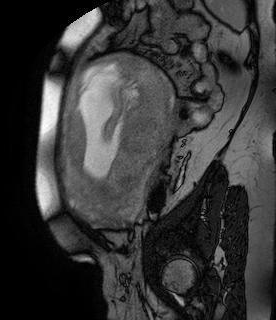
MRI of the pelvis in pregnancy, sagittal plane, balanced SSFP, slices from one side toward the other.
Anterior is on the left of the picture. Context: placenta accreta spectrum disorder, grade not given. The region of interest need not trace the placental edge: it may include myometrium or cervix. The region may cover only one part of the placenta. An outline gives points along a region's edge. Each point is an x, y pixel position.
Image 1: placental region of interest, outline (128, 53) (151, 61) (176, 92) (167, 160) (146, 191) (148, 218) (128, 227) (95, 230) (71, 212) (63, 186) (58, 146) (62, 111) (68, 97) (79, 112) (84, 130) (80, 163) (83, 174) (90, 180) (105, 179) (118, 158) (121, 126) (141, 95) (140, 87) (123, 70) (121, 56).
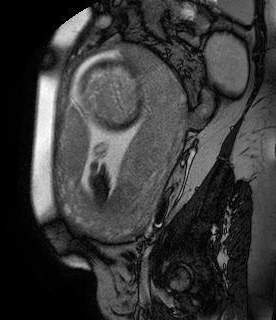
Image 2: region of interest, outline (125, 41) (152, 49) (174, 70) (186, 94) (188, 124) (151, 221) (140, 237) (114, 245) (71, 227) (60, 214) (54, 195) (53, 158) (62, 113) (73, 108) (86, 139) (77, 180) (85, 199) (99, 208) (117, 187) (125, 152) (147, 122) (149, 111) (143, 79) (119, 53).
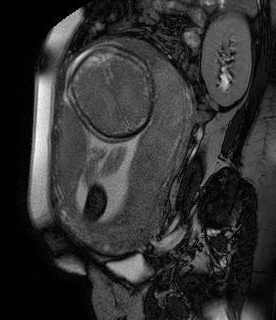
Image 3: region of interest, outline (132, 38) (150, 42) (177, 67) (190, 89) (194, 117) (185, 158) (172, 182) (168, 210) (157, 237) (141, 250) (108, 255) (79, 242) (53, 213) (52, 136) (63, 103) (79, 125) (84, 142) (84, 159) (75, 181) (76, 209) (92, 224) (118, 216) (127, 206) (129, 172) (135, 152) (154, 120) (158, 100) (148, 58) (120, 41).
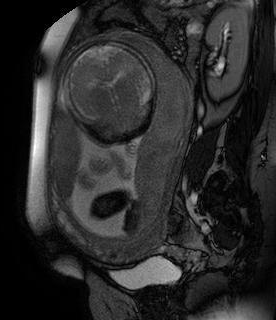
Image 4: region of interest, outline (124, 31) (138, 33) (165, 50) (189, 80) (193, 107) (162, 255) (120, 265) (100, 262) (62, 234) (49, 208) (48, 170) (51, 121) (57, 107) (70, 119) (77, 134) (79, 156) (70, 191) (72, 215) (92, 235) (119, 239) (137, 234) (142, 215) (136, 161) (158, 111) (158, 81) (150, 61) (117, 37).
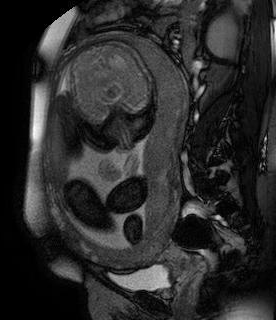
Image 5: region of interest, outline (130, 32) (161, 46) (182, 71) (187, 86) (187, 121) (179, 152) (178, 217) (161, 253) (147, 267) (138, 269) (106, 267) (86, 239) (122, 251) (145, 238) (149, 200) (145, 159) (158, 120) (159, 85) (141, 52) (122, 37).
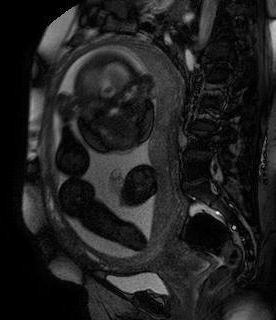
Image 6: region of interest, outline (122, 35) (143, 38) (156, 44) (170, 57) (185, 79) (182, 110) (177, 123) (177, 155) (179, 188) (186, 201) (187, 211) (179, 236) (185, 245) (212, 256) (204, 273) (189, 281) (165, 277) (153, 267) (149, 257) (158, 196) (158, 177) (150, 156) (150, 141) (157, 113) (157, 79) (150, 64) (132, 48) (118, 41).
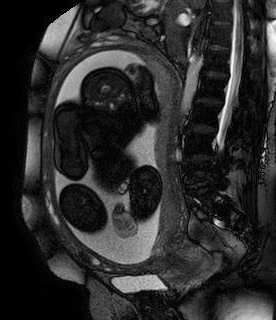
Image 7: region of interest, outline (138, 39) (152, 44) (165, 54) (179, 74) (182, 89) (174, 151) (187, 210) (188, 239) (218, 259) (213, 275) (183, 291) (161, 280) (153, 265) (165, 187) (156, 155) (156, 139) (163, 115) (155, 76) (142, 55) (130, 44).
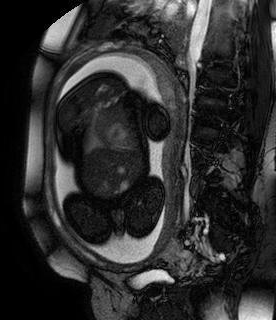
Image 8: region of interest, outline (130, 47) (154, 52) (162, 57) (182, 83) (186, 96) (187, 120) (178, 177) (180, 218) (173, 236) (179, 243) (180, 250) (170, 260) (161, 260) (154, 251) (163, 231) (166, 213) (163, 158) (172, 119) (155, 70) (143, 58) (130, 53).
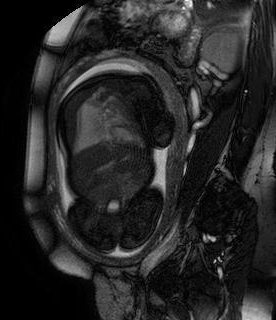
Image 9: region of interest, outline (144, 56) (160, 64) (175, 81) (181, 94) (186, 114) (185, 145) (180, 162) (172, 217) (163, 235) (151, 248) (148, 254) (147, 246) (156, 234) (165, 209) (168, 192) (167, 162) (169, 150) (176, 133) (177, 119) (170, 110) (160, 80) (141, 59).